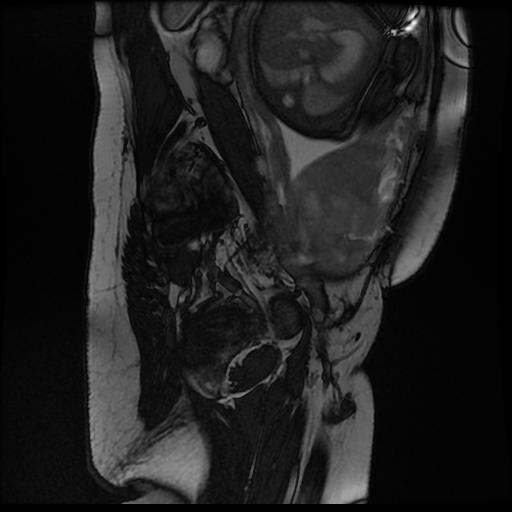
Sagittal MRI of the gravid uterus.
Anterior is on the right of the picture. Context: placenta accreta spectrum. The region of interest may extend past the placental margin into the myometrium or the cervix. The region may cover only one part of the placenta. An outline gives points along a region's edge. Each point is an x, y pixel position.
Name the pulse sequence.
Balanced steady-state free precession.
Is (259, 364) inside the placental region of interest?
No, it lies outside the region.
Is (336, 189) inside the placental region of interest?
Yes, it is inside.
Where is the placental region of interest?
Placental region of interest: outline (238, 12) (231, 39) (238, 87) (262, 157) (271, 248) (287, 270) (340, 281) (370, 257) (386, 228) (411, 155) (412, 110) (401, 102) (291, 181) (283, 131) (261, 105) (250, 75) (248, 22).